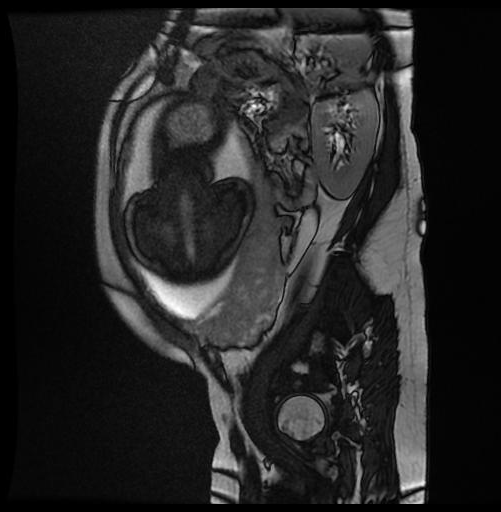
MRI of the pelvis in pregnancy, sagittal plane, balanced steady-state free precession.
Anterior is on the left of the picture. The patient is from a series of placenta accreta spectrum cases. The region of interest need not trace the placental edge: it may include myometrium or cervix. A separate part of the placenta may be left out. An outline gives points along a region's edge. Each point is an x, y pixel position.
The placenta accreta region of interest is at most about 30% as thick as it is long.
Position of the placenta accreta region of interest: outline 255,145 275,202 284,266 280,296 263,337 255,344 196,342 185,323 203,315 224,293 256,212 257,184 251,166.